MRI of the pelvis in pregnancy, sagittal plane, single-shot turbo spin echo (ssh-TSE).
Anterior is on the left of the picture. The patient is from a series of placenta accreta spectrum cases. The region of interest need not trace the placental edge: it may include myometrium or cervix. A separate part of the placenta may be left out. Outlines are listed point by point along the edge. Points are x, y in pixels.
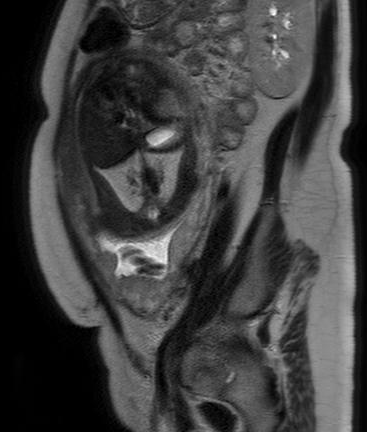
The placental region of interest spans about 30% of the picture's height. It fills about 2% of the picture.
{"placental region of interest": "outline 213,182 206,219 181,270 172,299 151,314 143,314 125,305 105,283 93,263 109,252 116,258 113,271 117,276 134,275 156,281 165,279 171,267 170,249 176,232 194,212"}